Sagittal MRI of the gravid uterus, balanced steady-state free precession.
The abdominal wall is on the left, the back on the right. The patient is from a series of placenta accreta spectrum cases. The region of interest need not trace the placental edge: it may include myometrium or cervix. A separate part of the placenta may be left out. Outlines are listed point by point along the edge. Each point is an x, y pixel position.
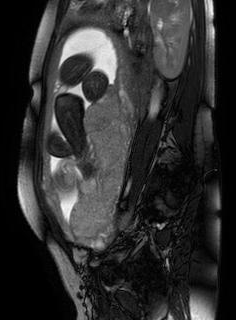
{"region of interest for placenta accreta": "outline 117,80 125,85 136,112 135,122 118,206 116,234 105,249 96,250 71,242 61,229 70,224 72,208 79,200 79,183 88,183 98,176 99,163 88,129 87,110 98,103"}
From top to bottom the region covers roughly 55% of the picture.